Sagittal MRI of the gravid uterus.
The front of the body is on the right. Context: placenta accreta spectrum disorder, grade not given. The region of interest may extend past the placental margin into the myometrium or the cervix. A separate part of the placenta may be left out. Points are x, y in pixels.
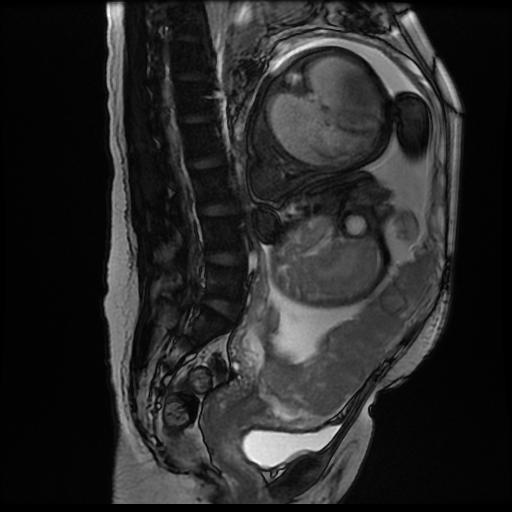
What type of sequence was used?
Balanced SSFP.
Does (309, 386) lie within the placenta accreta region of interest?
Yes, it lies within the region.
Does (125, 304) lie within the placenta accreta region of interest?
No, it is outside.
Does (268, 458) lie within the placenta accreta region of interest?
No, it lies outside the region.